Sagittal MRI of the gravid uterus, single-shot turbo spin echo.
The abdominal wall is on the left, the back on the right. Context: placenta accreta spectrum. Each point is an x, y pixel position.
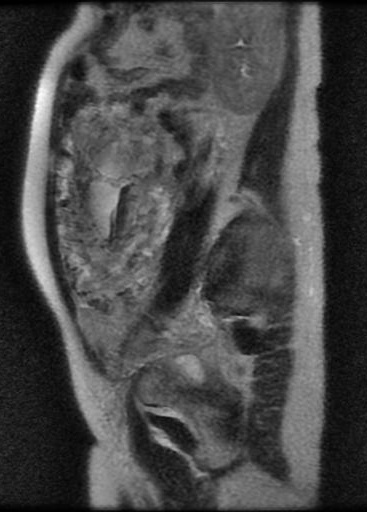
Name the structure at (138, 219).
Placenta.
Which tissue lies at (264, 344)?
Hip bone.
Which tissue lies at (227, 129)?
Iliopsoas muscle.
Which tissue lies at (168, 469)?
Hip or thigh muscle.
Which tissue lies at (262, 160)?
Paraspinal muscle.